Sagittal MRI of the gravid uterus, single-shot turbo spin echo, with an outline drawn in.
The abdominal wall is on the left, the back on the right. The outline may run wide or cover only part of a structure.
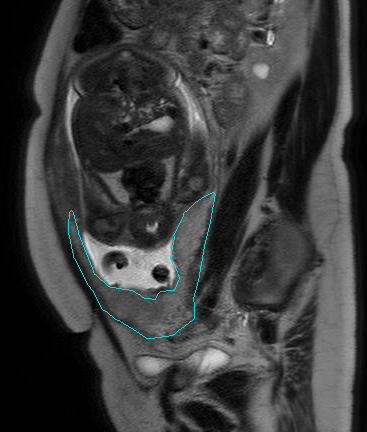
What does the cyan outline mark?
The placenta accreta region of interest. It spans about 35% of the picture's height. It takes up about 4% of the picture's area.